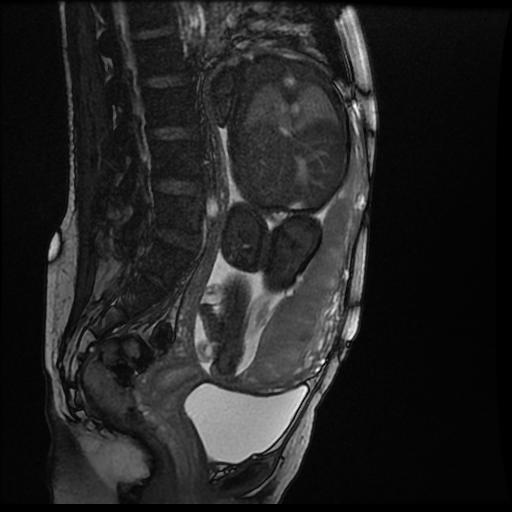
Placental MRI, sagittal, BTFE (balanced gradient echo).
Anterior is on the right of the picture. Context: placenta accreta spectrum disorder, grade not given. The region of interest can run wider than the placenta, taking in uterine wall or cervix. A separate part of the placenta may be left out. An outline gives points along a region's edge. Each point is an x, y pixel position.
- The placental region of interest spans about 60% of the picture's height.
Position of the placental region of interest: outline 357,110 351,163 337,204 325,218 313,260 299,287 279,308 249,368 224,382 224,387 253,393 292,388 319,368 330,346 341,317 349,249 369,192 367,131; outline 176,340 134,385 142,402 157,415 165,417 177,410 186,394 204,380.